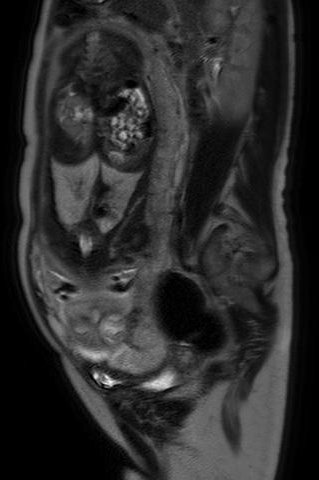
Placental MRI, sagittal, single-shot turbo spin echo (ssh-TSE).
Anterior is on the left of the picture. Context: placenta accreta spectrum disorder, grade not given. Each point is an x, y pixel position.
{"paraspinal muscle": "(266, 105)", "iliopsoas muscle": "(214, 156)", "fetal limb": "(123, 184)", "rectum or sigmoid colon": "(204, 329)"}